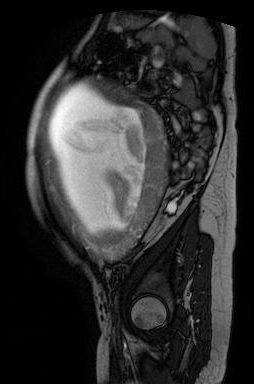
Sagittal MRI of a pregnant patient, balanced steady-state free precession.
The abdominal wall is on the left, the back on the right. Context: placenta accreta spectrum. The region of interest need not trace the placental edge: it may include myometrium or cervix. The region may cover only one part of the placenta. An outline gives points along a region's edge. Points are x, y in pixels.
Region of interest for placenta accreta: outline (150, 106) (161, 118) (167, 147) (167, 181) (152, 216) (136, 243) (118, 258) (101, 258) (82, 241) (79, 221) (93, 235) (105, 231) (124, 231) (131, 222) (144, 196) (143, 113).
- The region fills about 4% of the picture.